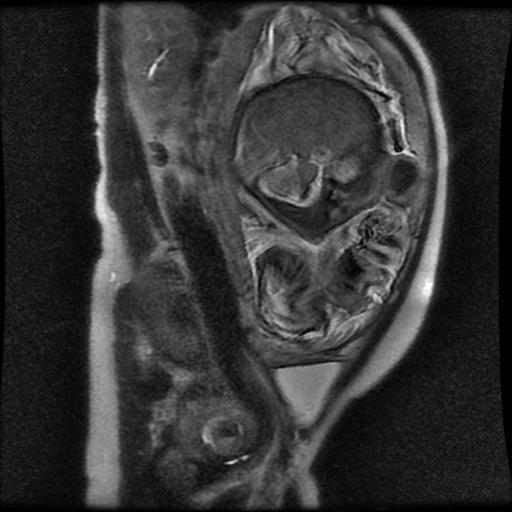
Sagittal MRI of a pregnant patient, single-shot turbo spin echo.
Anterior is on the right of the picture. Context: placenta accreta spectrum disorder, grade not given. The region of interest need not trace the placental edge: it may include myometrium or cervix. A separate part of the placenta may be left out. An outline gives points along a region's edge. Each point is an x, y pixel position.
The region of interest for placenta accreta spans about 70% of the picture's height. It takes up about 4% of the picture's area.
Region of interest for placenta accreta: outline (243, 11) (222, 28) (199, 63) (194, 118) (198, 184) (218, 234) (251, 351) (265, 367) (310, 362) (305, 349) (264, 331) (252, 309) (249, 269) (237, 214) (227, 192) (224, 136) (262, 23) (262, 18).